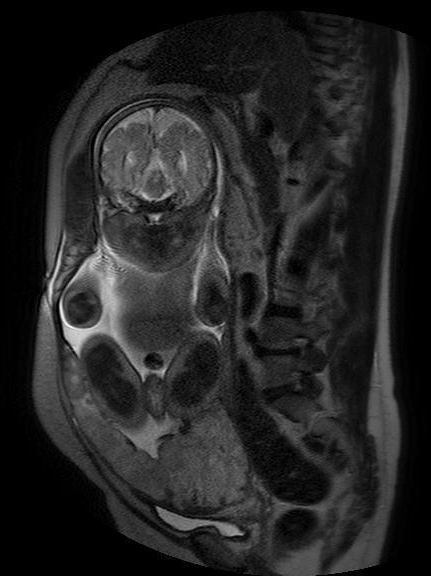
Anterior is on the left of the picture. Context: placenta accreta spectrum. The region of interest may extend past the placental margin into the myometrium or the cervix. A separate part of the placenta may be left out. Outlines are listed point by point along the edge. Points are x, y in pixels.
Sagittal MRI of the gravid uterus, single-shot turbo spin echo.
The placental region of interest fills about 5% of the picture.
Placental region of interest: outline (63, 343) (74, 353) (83, 387) (103, 421) (152, 458) (158, 458) (163, 442) (176, 439) (224, 399) (247, 477) (258, 483) (269, 502) (257, 523) (185, 514) (159, 505) (122, 479) (76, 424) (59, 373).